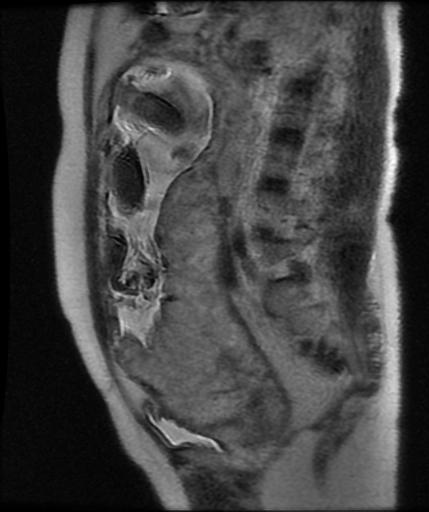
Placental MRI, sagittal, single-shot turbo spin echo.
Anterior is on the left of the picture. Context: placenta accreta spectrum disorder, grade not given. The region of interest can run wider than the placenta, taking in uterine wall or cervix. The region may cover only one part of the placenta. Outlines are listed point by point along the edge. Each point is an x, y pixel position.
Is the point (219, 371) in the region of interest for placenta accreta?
Yes.
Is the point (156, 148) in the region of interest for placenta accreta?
No, it is outside.
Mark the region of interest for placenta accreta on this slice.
Region of interest for placenta accreta: outline 208,162 221,188 227,293 287,410 257,451 233,450 165,418 119,358 128,336 153,348 161,305 171,297 164,289 169,266 155,232 163,200 182,175.